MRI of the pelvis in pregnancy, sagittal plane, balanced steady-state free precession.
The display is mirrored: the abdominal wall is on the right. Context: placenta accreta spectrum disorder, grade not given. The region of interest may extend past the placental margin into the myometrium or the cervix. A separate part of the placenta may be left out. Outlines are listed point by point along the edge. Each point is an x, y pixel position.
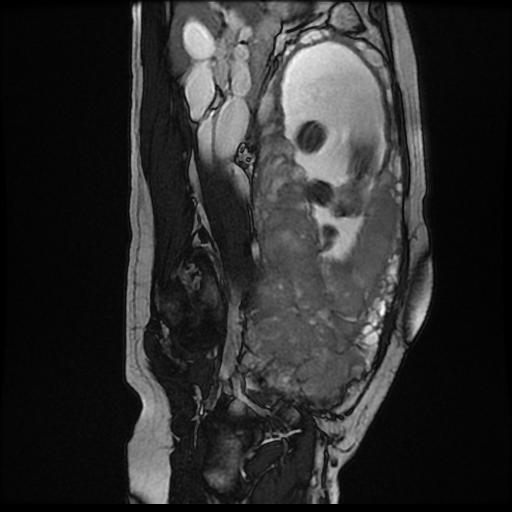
The placental region of interest spans about 65% of the picture's height. It fills about 11% of the picture.
{"placental region of interest": "outline 275,80 260,89 255,198 261,275 239,340 258,379 300,403 328,409 369,374 377,357 395,293 401,210 396,180 386,174 344,258 322,266 312,207 275,120"}